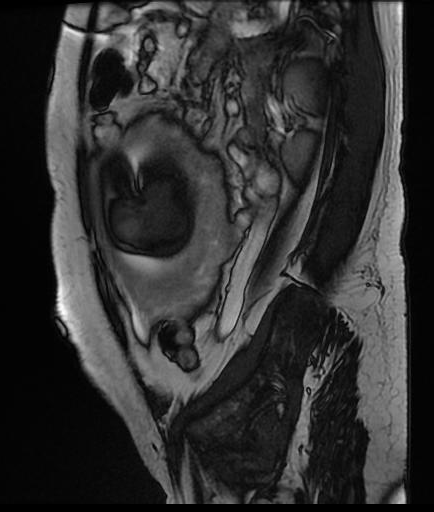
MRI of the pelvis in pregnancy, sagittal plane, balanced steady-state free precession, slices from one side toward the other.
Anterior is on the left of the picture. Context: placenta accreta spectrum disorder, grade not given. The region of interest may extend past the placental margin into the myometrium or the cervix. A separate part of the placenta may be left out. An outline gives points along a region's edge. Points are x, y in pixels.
Image 1: region of interest for placenta accreta, outline (148, 113) (188, 132) (202, 152) (212, 151) (226, 188) (230, 251) (209, 299) (191, 316) (144, 312) (127, 300) (102, 257) (102, 249) (128, 268) (152, 275) (186, 257) (194, 241) (197, 196) (187, 167) (166, 145) (150, 139) (125, 145) (124, 135) (131, 122).
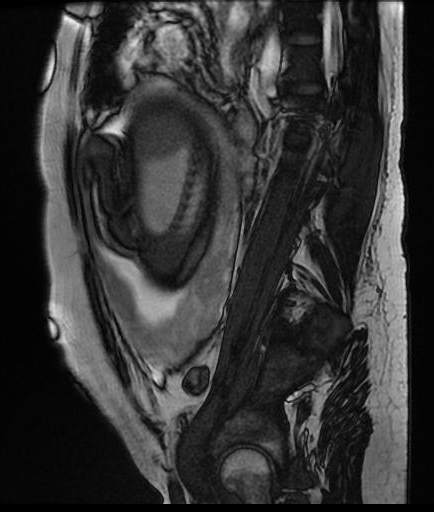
Image 2: region of interest, outline (220, 118) (237, 146) (241, 188) (240, 233) (228, 297) (206, 341) (187, 364) (166, 374) (149, 369) (129, 349) (107, 303) (94, 250) (112, 277) (128, 284) (132, 310) (146, 326) (151, 330) (167, 327) (200, 273) (214, 239) (223, 183).
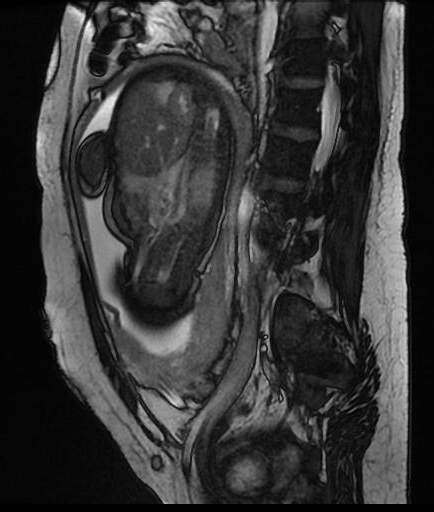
Image 3: region of interest, outline (225, 95) (233, 97) (252, 122) (252, 148) (244, 166) (235, 217) (236, 270) (231, 319) (214, 360) (199, 379) (174, 392) (140, 386) (125, 371) (113, 351) (106, 332) (106, 314) (115, 327) (157, 357) (180, 353) (191, 342) (194, 321) (228, 215) (238, 163) (238, 133).
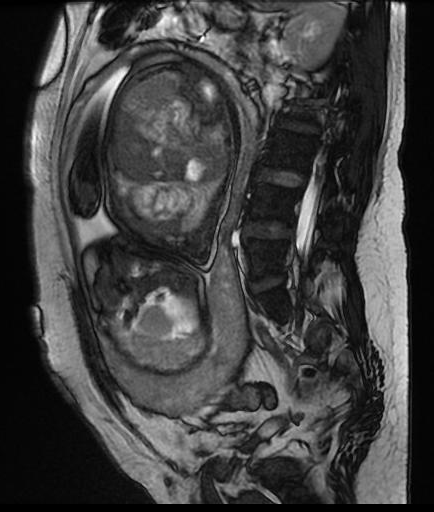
Image 4: region of interest, outline (238, 94) (249, 97) (260, 119) (240, 212) (230, 236) (246, 318) (246, 348) (241, 370) (228, 383) (199, 408) (171, 418) (161, 411) (140, 408) (116, 385) (103, 360) (97, 335) (103, 336) (126, 367) (160, 378) (189, 373) (212, 357) (216, 340) (212, 287) (238, 175) (243, 135).
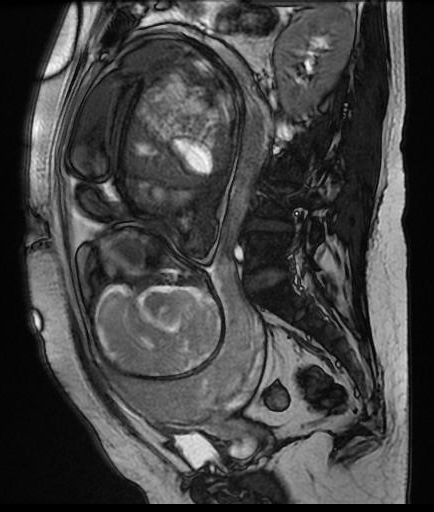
Image 5: region of interest, outline (259, 89) (270, 109) (270, 137) (234, 247) (236, 276) (265, 331) (259, 380) (232, 418) (184, 430) (153, 425) (121, 399) (93, 362) (133, 382) (173, 382) (198, 376) (218, 358) (229, 333) (219, 261) (243, 155) (248, 93).
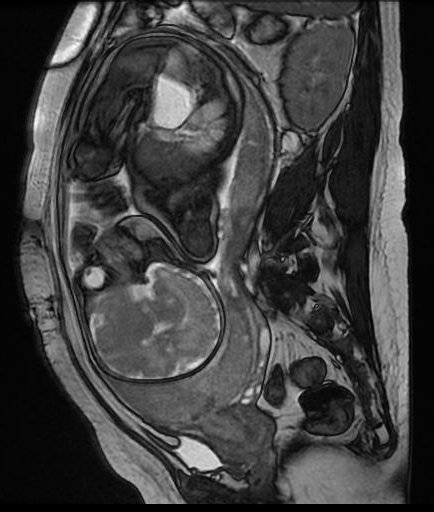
Image 6: region of interest, outline (258, 90) (276, 130) (274, 158) (254, 231) (237, 269) (268, 325) (267, 364) (257, 405) (272, 420) (273, 432) (272, 445) (248, 459) (222, 447) (203, 428) (175, 429) (140, 418) (102, 376) (132, 385) (164, 386) (193, 379) (215, 368) (226, 356) (230, 316) (220, 279) (225, 250) (234, 233) (229, 210) (233, 178) (250, 96).
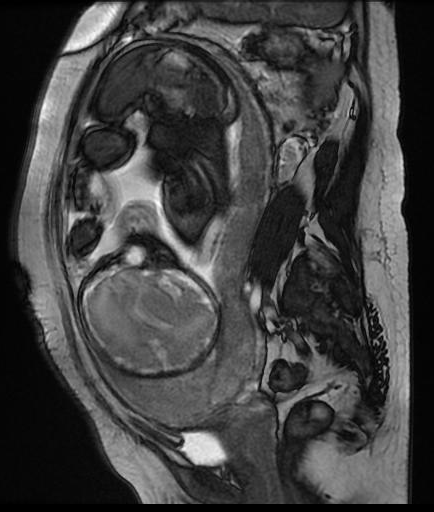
Image 7: region of interest, outline (215, 54) (230, 54) (248, 75) (272, 128) (270, 194) (242, 286) (246, 304) (264, 334) (257, 388) (272, 408) (276, 438) (268, 453) (246, 457) (224, 441) (218, 427) (182, 430) (140, 415) (102, 380) (94, 357) (113, 375) (138, 385) (191, 375) (210, 364) (221, 348) (224, 304) (214, 277) (241, 206) (246, 123) (240, 91).
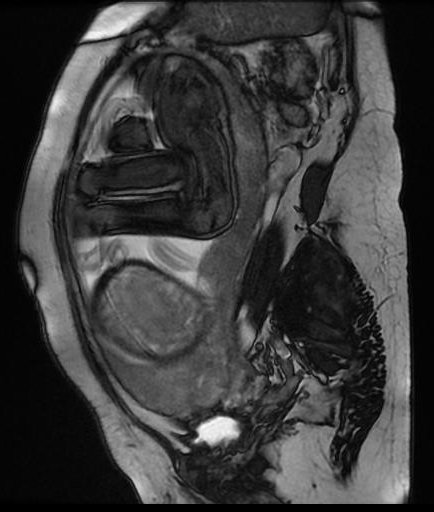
Image 8: region of interest, outline (209, 56) (239, 84) (254, 110) (264, 139) (267, 182) (257, 238) (232, 320) (238, 358) (227, 396) (209, 414) (175, 417) (147, 410) (136, 401) (111, 372) (95, 342) (131, 365) (164, 365) (186, 361) (202, 349) (216, 325) (218, 298) (202, 265) (232, 229) (243, 203) (232, 104) (209, 64).
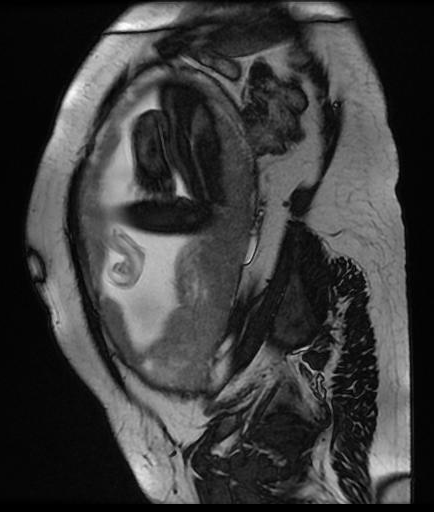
Image 9: region of interest, outline (203, 75) (226, 94) (243, 119) (256, 179) (251, 232) (224, 330) (208, 379) (198, 392) (189, 394) (157, 386) (134, 371) (121, 355) (92, 297) (80, 245) (77, 201) (97, 134) (103, 124) (111, 124) (117, 139) (96, 188) (105, 238) (100, 289) (119, 312) (130, 351) (147, 351) (160, 341) (181, 304) (177, 263) (183, 250) (211, 234) (228, 204) (220, 136).